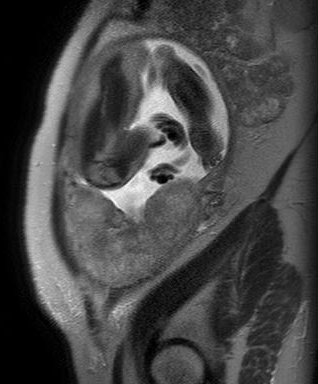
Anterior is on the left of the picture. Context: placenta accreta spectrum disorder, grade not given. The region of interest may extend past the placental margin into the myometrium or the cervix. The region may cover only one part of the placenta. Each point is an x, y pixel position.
MRI of the pelvis in pregnancy, sagittal plane.
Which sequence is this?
Single-shot turbo spin echo (ssh-TSE).
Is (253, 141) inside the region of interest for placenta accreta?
No, it lies outside the region.
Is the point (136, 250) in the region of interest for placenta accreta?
Yes, it is inside.
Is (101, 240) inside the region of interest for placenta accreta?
Yes, it lies within the region.